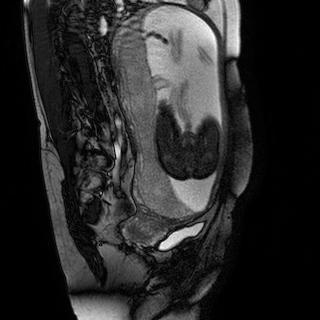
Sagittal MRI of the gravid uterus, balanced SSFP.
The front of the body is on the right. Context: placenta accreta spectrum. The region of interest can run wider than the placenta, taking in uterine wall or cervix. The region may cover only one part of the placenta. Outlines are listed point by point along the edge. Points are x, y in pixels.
From top to bottom the region of interest for placenta accreta covers roughly 75% of the picture. At its thickest the region measures about 20% of its long extent.
Position of the region of interest for placenta accreta: outline 141,10 115,30 110,59 117,99 135,149 131,191 136,212 122,220 120,231 127,243 148,246 199,216 175,197 153,157 154,86 145,63.